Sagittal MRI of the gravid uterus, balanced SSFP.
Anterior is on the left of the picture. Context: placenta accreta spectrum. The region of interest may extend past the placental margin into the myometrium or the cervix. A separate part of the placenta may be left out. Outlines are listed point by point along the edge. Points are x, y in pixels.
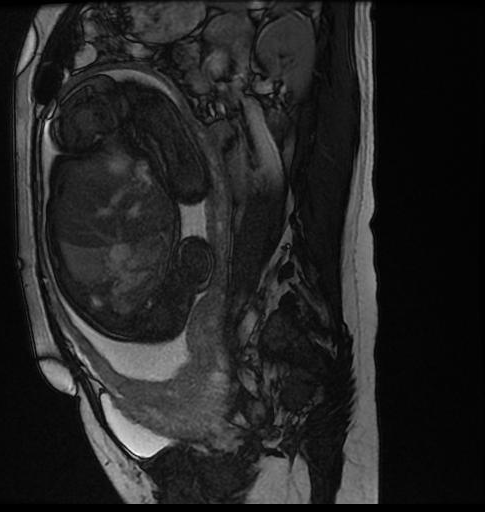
Position of the placental region of interest: outline 213,286 226,294 224,347 231,368 228,407 208,435 188,439 158,434 122,414 70,352 70,341 84,340 117,375 130,381 171,383 194,356 188,343 189,322 196,303.
- From top to bottom the region covers roughly 30% of the picture.
- It fills about 4% of the picture.